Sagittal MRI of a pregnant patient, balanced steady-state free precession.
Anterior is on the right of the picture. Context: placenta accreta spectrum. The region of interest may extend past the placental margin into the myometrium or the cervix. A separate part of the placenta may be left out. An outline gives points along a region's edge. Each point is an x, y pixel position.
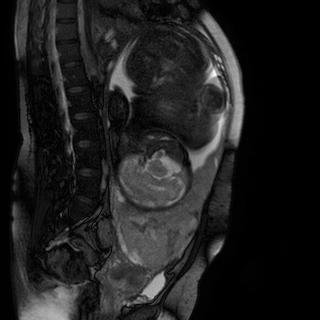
Placenta accreta region of interest: outline 223,148 210,155 176,208 141,213 119,203 111,194 116,243 98,271 99,279 110,289 140,291 155,272 176,262 199,226.
The region spans about 45% of the picture's height.